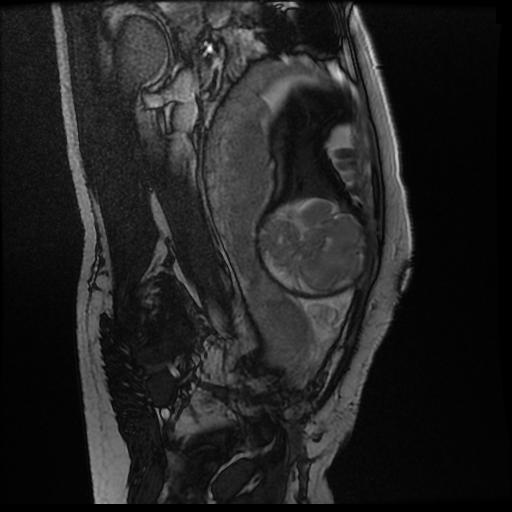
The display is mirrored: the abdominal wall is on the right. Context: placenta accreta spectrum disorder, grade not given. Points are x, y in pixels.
Sagittal MRI of a pregnant patient, balanced SSFP.
Position of the paraspinal muscle: (110, 111) and (122, 179).
Position of the placenta: (255, 167) and (283, 313).
Position of the iliopsoas muscle: (192, 238).
Position of the gluteal muscle: (133, 398).
Position of the subcutaneous fat: (114, 460).